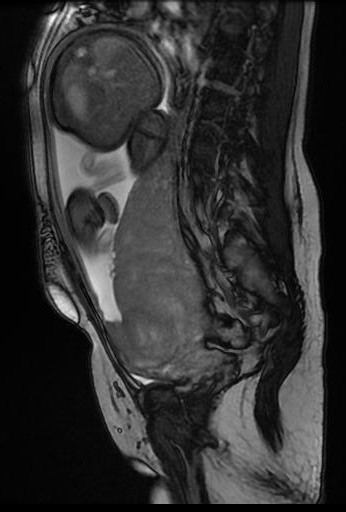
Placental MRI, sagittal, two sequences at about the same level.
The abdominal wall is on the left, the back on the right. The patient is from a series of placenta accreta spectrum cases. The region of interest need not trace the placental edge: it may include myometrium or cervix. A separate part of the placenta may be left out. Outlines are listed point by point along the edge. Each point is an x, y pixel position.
Image 1, balanced SSFP: region of interest for placenta accreta, outline (169, 155) (176, 162) (178, 228) (198, 273) (201, 338) (176, 366) (138, 373) (118, 360) (104, 329) (123, 322) (113, 292) (115, 239) (130, 191).
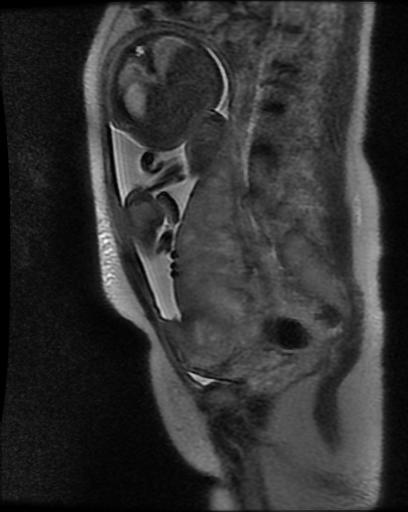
Image 2, single-shot fast spin echo: region of interest, outline (235, 141) (241, 144) (238, 183) (273, 312) (262, 321) (254, 347) (232, 365) (197, 368) (175, 355) (158, 318) (175, 324) (183, 318) (174, 281) (175, 239) (198, 181).